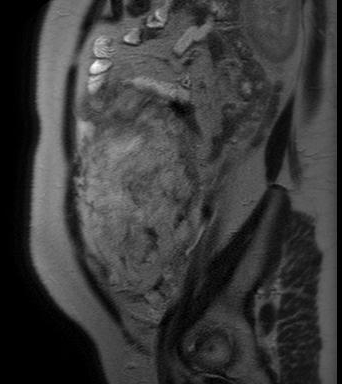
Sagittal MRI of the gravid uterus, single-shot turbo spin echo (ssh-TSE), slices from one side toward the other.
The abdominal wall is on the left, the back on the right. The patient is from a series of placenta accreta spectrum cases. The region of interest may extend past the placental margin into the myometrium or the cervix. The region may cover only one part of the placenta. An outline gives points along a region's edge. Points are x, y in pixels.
Image 1: placenta accreta region of interest, outline 123,90 153,96 174,109 195,151 198,223 187,241 176,296 156,317 140,316 115,293 87,255 80,221 76,155 85,137 102,129 80,111.
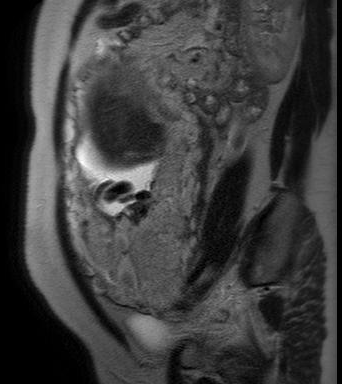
Image 2: region of interest, outline 145,53 202,117 209,136 191,252 181,286 170,305 158,313 136,310 96,290 67,238 64,199 67,137 81,186 95,209 102,215 121,214 132,223 145,217 171,144 144,76.
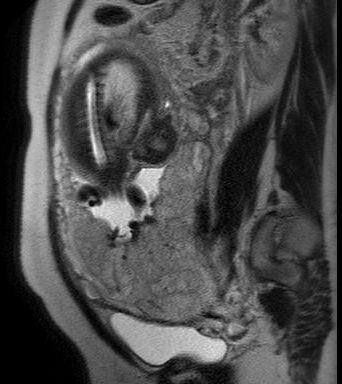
Image 3: region of interest, outline 208,131 196,229 221,292 218,310 206,320 172,324 128,314 79,288 67,268 57,221 59,183 71,208 83,208 93,221 106,225 111,243 131,244 146,236 172,160 192,136.
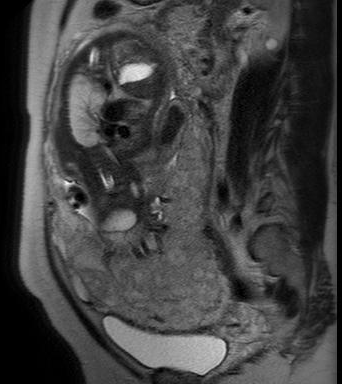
Image 4: region of interest, outline 199,115 205,117 212,151 205,220 228,295 233,304 248,307 249,327 239,341 217,334 151,330 89,305 75,294 52,230 47,152 63,199 75,215 91,223 101,249 128,260 152,261 163,248 162,195 187,131.
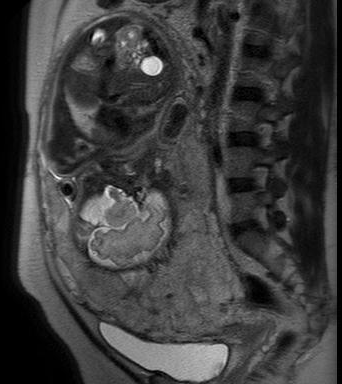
Image 5: region of interest, outline 202,111 218,223 243,299 248,307 272,316 276,324 271,339 253,345 149,341 100,320 65,285 43,220 41,157 62,200 79,257 95,271 129,286 143,284 175,255 179,227 164,161.
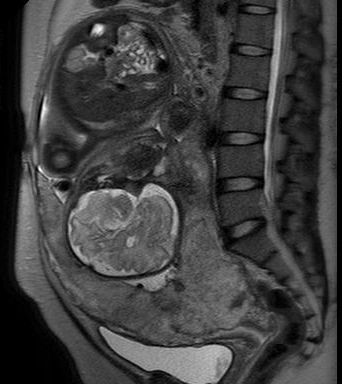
Image 6: region of interest, outline 204,113 199,131 210,158 213,231 228,262 243,267 252,300 272,318 270,333 251,347 226,340 172,345 109,330 79,308 56,277 44,249 38,173 62,204 61,239 79,269 140,290 159,290 174,279 187,204 170,175 168,157.
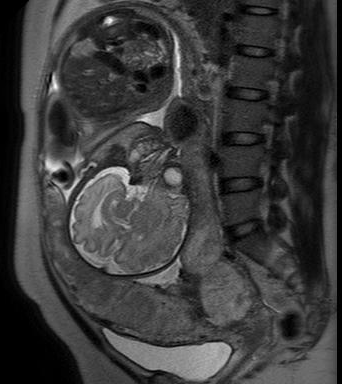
Image 7: region of interest, outline 210,128 204,150 223,225 222,242 245,266 259,301 274,314 271,343 258,349 241,350 215,339 157,344 112,330 72,300 46,240 45,176 62,194 65,244 80,263 103,278 140,282 152,289 181,282 183,250 194,220 185,153.
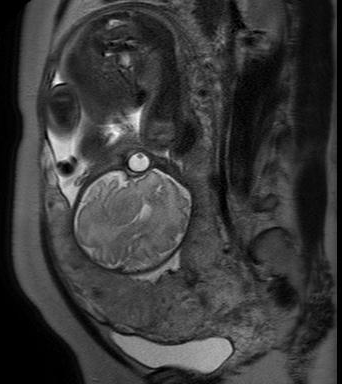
Image 8: region of interest, outline 211,110 213,194 222,223 249,265 254,302 230,327 174,342 158,342 106,324 85,312 71,294 55,256 43,206 44,140 53,184 68,206 66,227 76,251 113,278 154,285 180,268 184,241 198,209 185,162 200,143.
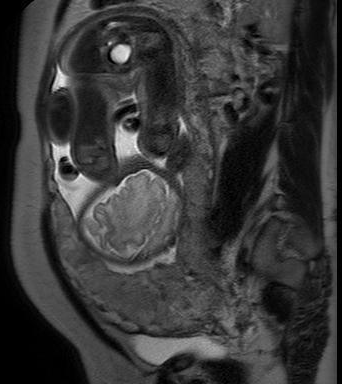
Image 9: region of interest, outline 205,135 214,151 207,243 230,291 234,331 225,339 122,331 79,297 64,271 50,207 59,194 81,243 108,271 135,277 153,265 169,265 178,254 188,208 184,172.
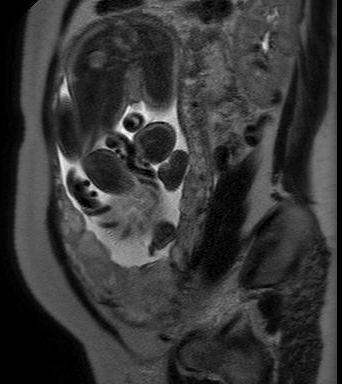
Image 10: region of interest, outline 206,146 211,187 200,232 191,249 189,279 180,313 173,320 159,325 128,323 91,292 72,265 63,234 63,203 80,217 81,233 92,233 95,242 103,244 107,250 108,258 121,268 144,269 166,262 180,226 185,175 193,149.
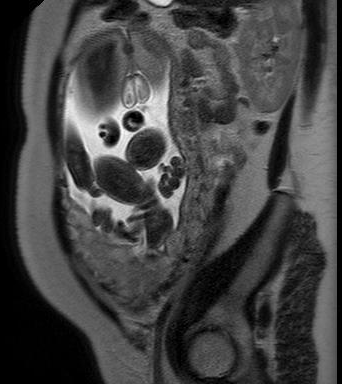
Image 11: region of interest, outline 201,170 206,171 207,220 194,248 168,292 154,307 141,312 126,311 88,273 71,247 64,209 67,200 83,211 95,230 106,233 143,258 157,250 165,251 165,241 180,227 179,209 185,201 192,175.
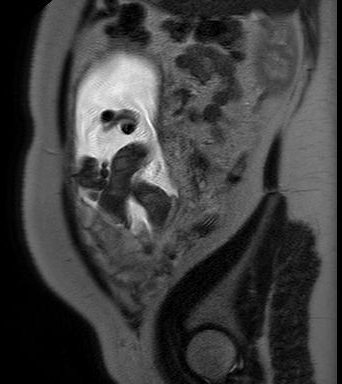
Image 12: region of interest, outline 172,75 177,110 194,159 194,217 176,252 157,274 121,277 84,240 73,216 72,190 101,220 139,247 151,252 168,239 180,214 179,188 162,136 163,89.